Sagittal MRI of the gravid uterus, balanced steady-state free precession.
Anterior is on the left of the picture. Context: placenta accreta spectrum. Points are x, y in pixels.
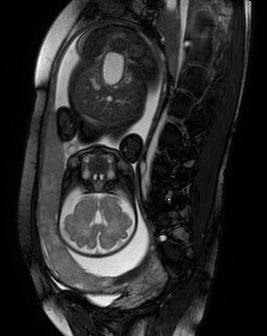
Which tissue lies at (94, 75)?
Fetal trunk.
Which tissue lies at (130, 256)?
Amniotic fluid.
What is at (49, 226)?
Placenta.
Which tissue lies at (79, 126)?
Fetal limb.